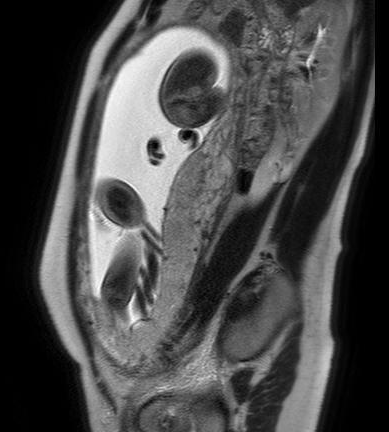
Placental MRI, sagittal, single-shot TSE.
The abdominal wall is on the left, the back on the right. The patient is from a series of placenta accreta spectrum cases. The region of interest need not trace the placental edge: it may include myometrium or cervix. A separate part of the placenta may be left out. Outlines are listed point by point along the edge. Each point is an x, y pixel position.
- From top to bottom the placenta accreta region of interest covers roughly 50% of the picture.
- At its thickest the region measures about 20% of its long extent.
Position of the placenta accreta region of interest: outline 210,145 230,147 235,159 216,224 186,291 177,337 147,368 124,365 91,337 85,297 101,299 112,311 110,323 122,332 132,333 148,320 160,294 164,215 172,186 191,153.